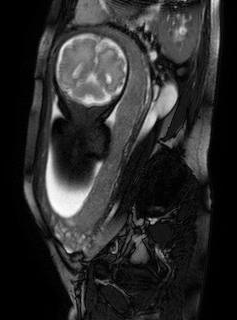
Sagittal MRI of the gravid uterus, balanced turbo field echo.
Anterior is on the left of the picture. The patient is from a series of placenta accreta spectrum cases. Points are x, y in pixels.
Maternal kidney: (162, 28).
Fetal brain: (83, 54).
Iliopsoas muscle: (187, 113).
Fetal face or neck: (82, 117).
Fetal trunk: (78, 163).
Placenta: (95, 205).